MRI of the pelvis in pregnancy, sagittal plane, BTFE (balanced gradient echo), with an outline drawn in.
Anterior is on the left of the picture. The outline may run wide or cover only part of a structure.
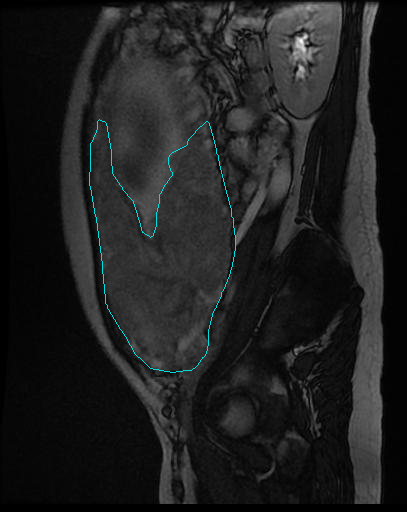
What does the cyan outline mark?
The placental region of interest. It spans about 50% of the picture's height. It fills about 11% of the picture.